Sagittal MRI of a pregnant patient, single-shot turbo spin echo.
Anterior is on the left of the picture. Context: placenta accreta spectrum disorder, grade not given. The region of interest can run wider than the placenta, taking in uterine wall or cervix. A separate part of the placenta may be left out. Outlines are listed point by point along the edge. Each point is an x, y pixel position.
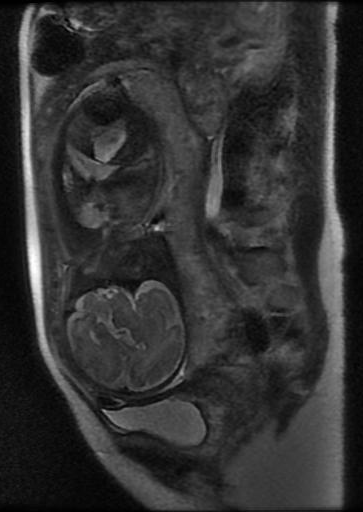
- The placenta accreta region of interest fills about 8% of the picture.
Placenta accreta region of interest: outline (147, 71) (173, 83) (182, 113) (206, 144) (199, 231) (209, 264) (235, 310) (235, 325) (218, 363) (245, 365) (255, 372) (263, 394) (254, 414) (229, 431) (220, 408) (184, 392) (188, 319) (167, 230) (173, 170) (157, 119) (131, 97) (126, 82) (127, 72).